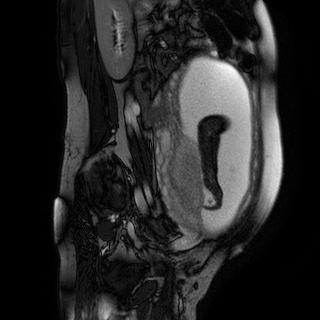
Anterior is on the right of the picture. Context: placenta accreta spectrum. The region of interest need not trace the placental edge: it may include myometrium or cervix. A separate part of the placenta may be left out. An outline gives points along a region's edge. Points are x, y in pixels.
MRI of the pelvis in pregnancy, sagittal plane, balanced steady-state free precession.
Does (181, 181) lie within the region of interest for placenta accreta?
Yes, it is inside.
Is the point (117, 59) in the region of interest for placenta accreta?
No.
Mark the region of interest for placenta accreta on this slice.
Region of interest for placenta accreta: outline 169,130 157,132 153,145 155,177 161,204 170,221 183,234 204,238 199,218 201,191 194,143.